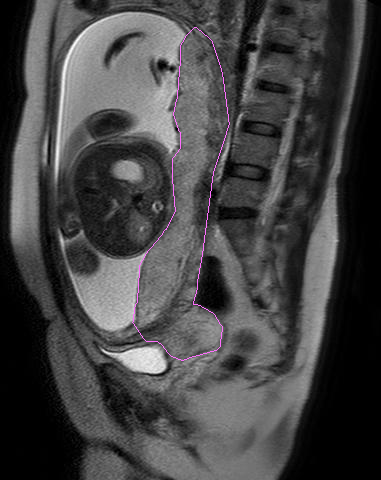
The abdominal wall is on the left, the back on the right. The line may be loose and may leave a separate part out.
Sagittal MRI of the gravid uterus, single-shot TSE, with an outline drawn in.
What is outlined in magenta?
The region of interest for placenta accreta. It is at most about 15% as thick as it is long.